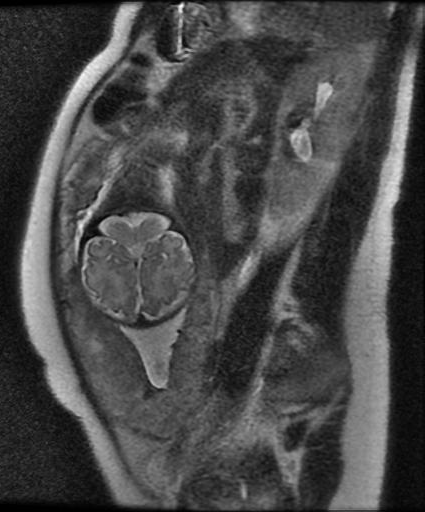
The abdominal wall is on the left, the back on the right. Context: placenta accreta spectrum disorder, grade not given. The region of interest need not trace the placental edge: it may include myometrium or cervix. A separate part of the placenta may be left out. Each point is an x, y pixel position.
MRI of the pelvis in pregnancy, sagittal plane.
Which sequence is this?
Single-shot TSE.
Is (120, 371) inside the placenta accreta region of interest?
Yes.
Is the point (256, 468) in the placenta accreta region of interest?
No, it lies outside the region.